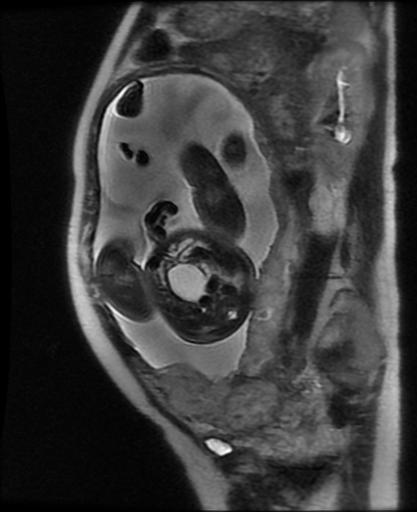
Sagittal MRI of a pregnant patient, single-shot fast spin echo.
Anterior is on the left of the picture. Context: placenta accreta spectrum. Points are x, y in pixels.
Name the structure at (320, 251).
Iliopsoas muscle.
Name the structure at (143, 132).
Amniotic fluid.
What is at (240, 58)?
Maternal bowel.
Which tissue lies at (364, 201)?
Paraspinal muscle.
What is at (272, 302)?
Myometrium.